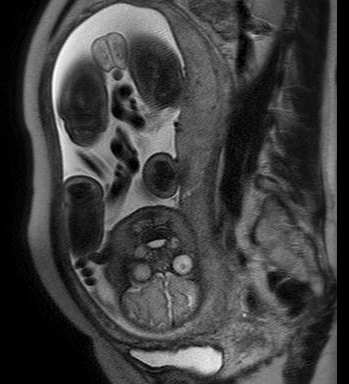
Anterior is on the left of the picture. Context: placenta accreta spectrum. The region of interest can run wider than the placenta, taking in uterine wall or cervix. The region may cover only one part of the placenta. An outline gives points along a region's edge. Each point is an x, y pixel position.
MRI of the pelvis in pregnancy, sagittal plane, single-shot turbo spin echo (ssh-TSE).
Position of the placenta accreta region of interest: outline 158,4 184,11 221,52 229,73 233,96 214,171 215,219 220,242 245,282 240,312 263,324 270,344 259,359 188,341 187,332 207,305 208,281 182,200 178,160 177,135 190,90 187,67.
Measurements: The region is at most about 15% as thick as it is long. It takes up about 11% of the picture's area.